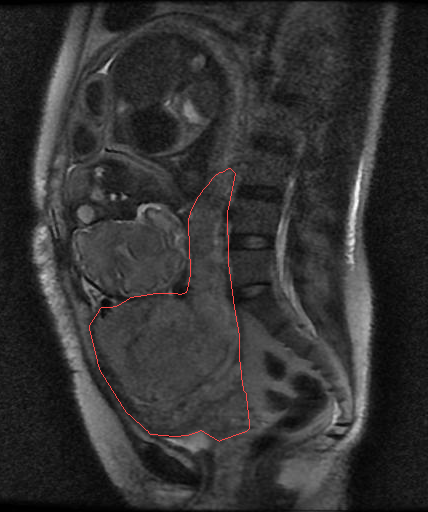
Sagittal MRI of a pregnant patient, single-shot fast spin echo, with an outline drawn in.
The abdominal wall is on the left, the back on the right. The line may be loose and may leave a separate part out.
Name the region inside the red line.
The placental region of interest. At its thickest the region measures about 50% of its long extent. It takes up about 10% of the picture's area.